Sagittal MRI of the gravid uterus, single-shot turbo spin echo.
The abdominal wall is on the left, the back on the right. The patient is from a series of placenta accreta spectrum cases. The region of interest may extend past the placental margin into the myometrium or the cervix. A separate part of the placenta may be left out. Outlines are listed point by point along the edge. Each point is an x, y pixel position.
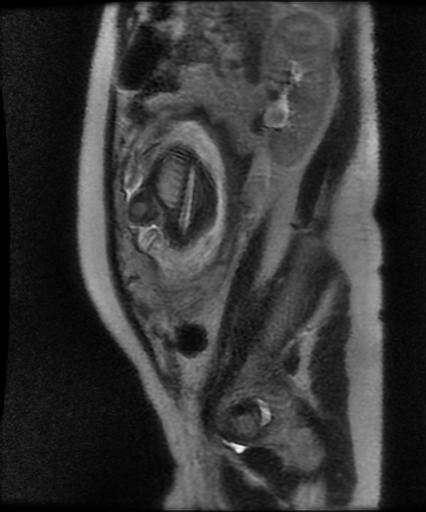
Placental region of interest: outline 119,189 121,216 136,250 144,260 158,268 162,288 180,292 204,276 226,253 221,272 203,303 167,328 151,322 137,300 121,261 117,232.
- From top to bottom the region covers roughly 25% of the picture.